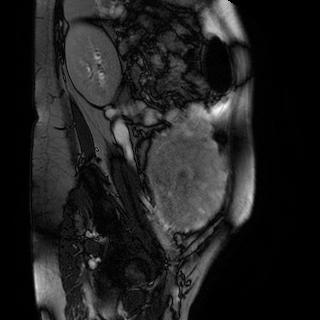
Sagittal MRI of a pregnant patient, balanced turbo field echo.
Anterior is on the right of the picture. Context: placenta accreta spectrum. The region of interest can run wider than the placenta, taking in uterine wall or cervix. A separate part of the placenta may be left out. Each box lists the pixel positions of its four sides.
- The placenta accreta region of interest fills about 6% of the picture.
Placenta accreta region of interest: box left=149, top=132, right=226, bottom=229.